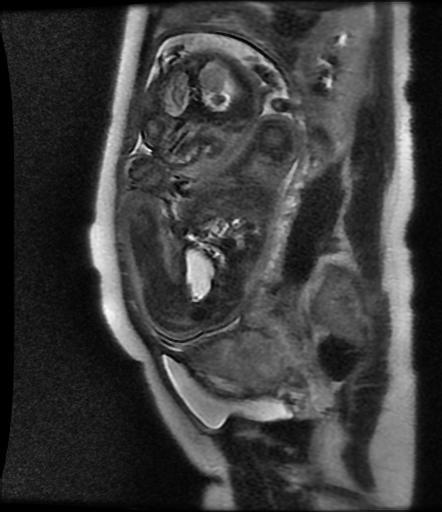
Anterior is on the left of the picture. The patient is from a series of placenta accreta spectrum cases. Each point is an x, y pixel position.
Sagittal MRI of a pregnant patient, single-shot turbo spin echo.
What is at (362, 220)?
Paraspinal muscle.
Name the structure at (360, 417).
Gluteal muscle.
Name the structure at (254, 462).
Hip or thigh muscle.
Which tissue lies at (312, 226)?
Iliopsoas muscle.
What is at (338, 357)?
Rectum or sigmoid colon.